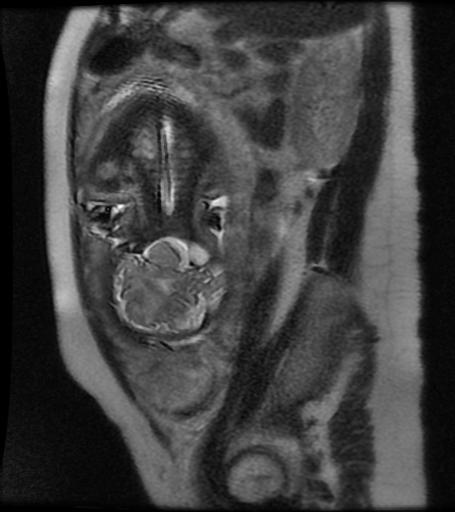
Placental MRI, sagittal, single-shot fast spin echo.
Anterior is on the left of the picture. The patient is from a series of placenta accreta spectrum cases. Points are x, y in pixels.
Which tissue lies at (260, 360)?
Iliopsoas muscle.
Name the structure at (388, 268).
Subcutaneous fat.
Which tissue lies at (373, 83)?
Paraspinal muscle.
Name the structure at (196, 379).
Placenta.
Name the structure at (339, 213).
Hip bone.